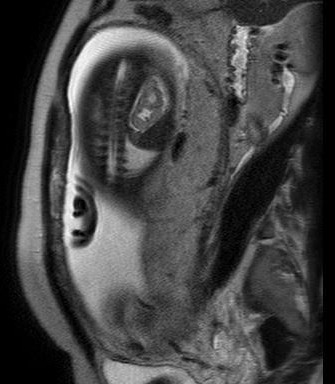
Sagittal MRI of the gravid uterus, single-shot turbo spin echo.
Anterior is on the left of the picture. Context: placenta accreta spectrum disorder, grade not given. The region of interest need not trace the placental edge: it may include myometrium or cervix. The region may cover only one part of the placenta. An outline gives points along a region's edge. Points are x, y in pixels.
The placenta accreta region of interest spans about 80% of the picture's height. At its thickest the region measures about 20% of its long extent.
Position of the placenta accreta region of interest: outline 197,65 215,78 227,134 222,185 204,254 210,328 192,354 173,363 156,363 144,356 162,326 149,283 145,240 171,161 186,138.